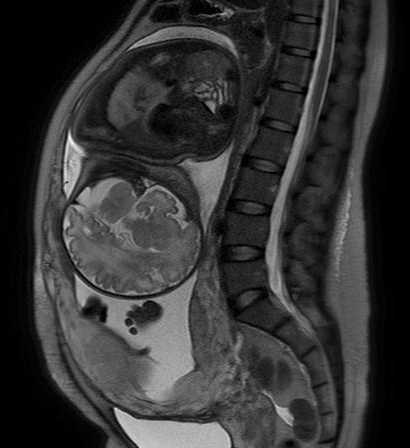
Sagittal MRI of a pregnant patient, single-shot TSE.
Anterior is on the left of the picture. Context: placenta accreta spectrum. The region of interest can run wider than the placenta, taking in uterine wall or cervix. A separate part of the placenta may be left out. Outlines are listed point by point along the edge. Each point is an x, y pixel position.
From top to bottom the placental region of interest covers roughly 50% of the picture.
Placental region of interest: outline 53,188 63,199 58,216 59,238 72,276 77,313 114,336 127,350 134,361 139,392 153,405 170,405 178,382 194,371 188,313 200,268 207,260 216,268 226,315 239,341 247,374 241,399 224,415 192,421 133,413 115,405 84,379 70,350 44,270 45,224.